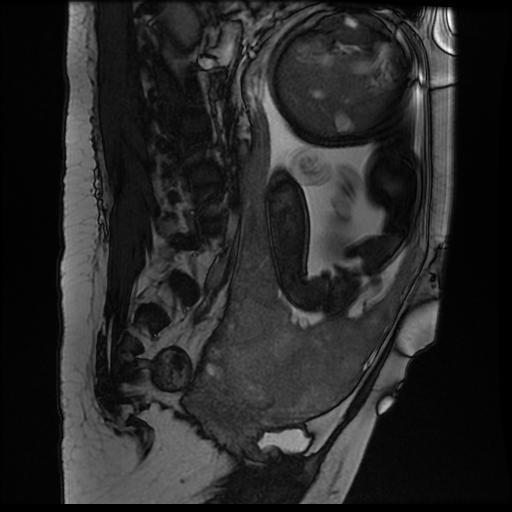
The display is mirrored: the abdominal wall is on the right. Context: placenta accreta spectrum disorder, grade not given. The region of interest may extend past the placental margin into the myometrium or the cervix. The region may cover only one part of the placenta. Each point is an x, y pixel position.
Sagittal MRI of a pregnant patient, balanced turbo field echo.
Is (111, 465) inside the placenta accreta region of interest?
No, it is outside.
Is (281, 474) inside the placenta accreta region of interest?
No, it is outside.
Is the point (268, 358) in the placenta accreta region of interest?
Yes, it is inside.